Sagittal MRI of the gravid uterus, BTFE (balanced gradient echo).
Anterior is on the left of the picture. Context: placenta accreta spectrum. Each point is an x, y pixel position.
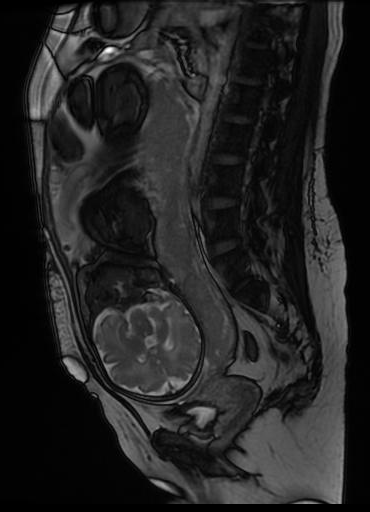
Maternal vertebral body: (261, 61) and (237, 137).
Placenta: (161, 94).
Fetal limb: (128, 253).
Subcutaneous fat: (300, 436).